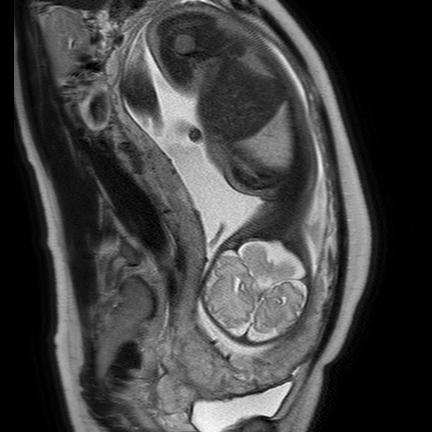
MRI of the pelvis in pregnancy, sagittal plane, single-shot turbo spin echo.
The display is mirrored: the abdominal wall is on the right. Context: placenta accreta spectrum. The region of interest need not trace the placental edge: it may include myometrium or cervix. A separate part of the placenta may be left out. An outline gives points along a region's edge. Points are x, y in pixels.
Position of the region of interest for placenta accreta: outline (120, 124) (124, 136) (140, 152) (147, 185) (182, 251) (182, 293) (175, 329) (166, 337) (161, 352) (165, 400) (175, 407) (184, 406) (206, 398) (257, 391) (285, 378) (293, 366) (308, 358) (316, 341) (325, 307) (328, 257) (321, 266) (316, 295) (300, 330) (249, 367) (232, 367) (208, 343) (195, 323) (195, 294) (204, 261) (204, 236) (188, 195) (163, 153) (147, 137).
Measurements: The region takes up about 7% of the picture's area.